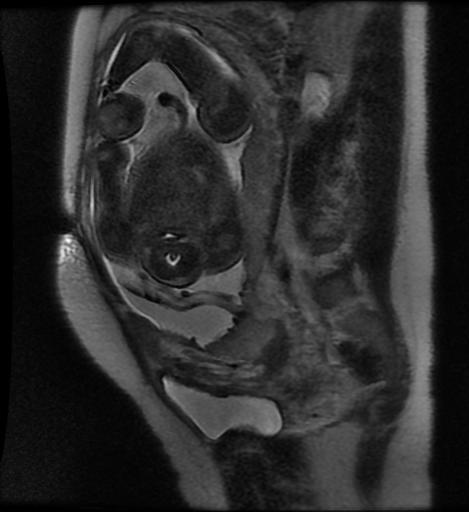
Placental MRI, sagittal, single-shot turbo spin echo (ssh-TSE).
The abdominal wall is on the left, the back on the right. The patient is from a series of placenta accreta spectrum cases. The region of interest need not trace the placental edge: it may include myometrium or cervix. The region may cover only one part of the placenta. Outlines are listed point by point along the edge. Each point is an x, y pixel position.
- The region of interest for placenta accreta fills about 8% of the picture.
- It is at most about 25% as thick as it is long.
Position of the region of interest for placenta accreta: outline 224,54 260,69 283,114 287,162 271,245 304,327 329,352 329,375 302,394 279,397 188,376 167,366 133,316 204,348 236,321 245,303 246,162 255,100.